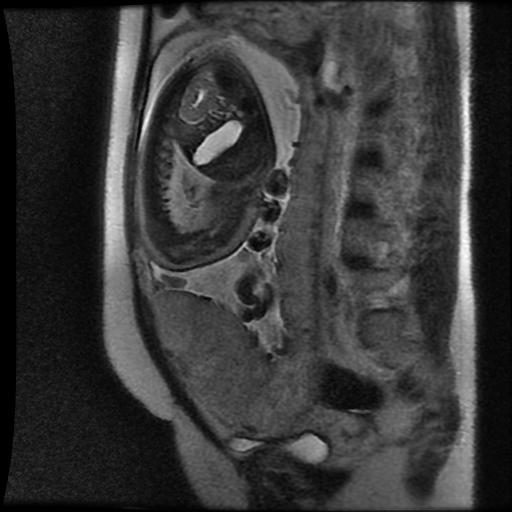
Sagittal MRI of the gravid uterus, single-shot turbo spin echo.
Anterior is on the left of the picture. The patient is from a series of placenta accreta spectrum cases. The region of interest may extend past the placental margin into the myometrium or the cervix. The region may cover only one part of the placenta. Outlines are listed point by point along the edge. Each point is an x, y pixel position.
Measurements: The placental region of interest fills about 8% of the picture. At its thickest the region measures about 25% of its long extent.
Placental region of interest: outline 305,102 319,103 329,122 318,206 314,351 305,431 298,438 285,440 243,438 194,398 159,340 150,301 161,292 213,301 238,320 271,360 283,353 290,336 276,246 293,191 294,151.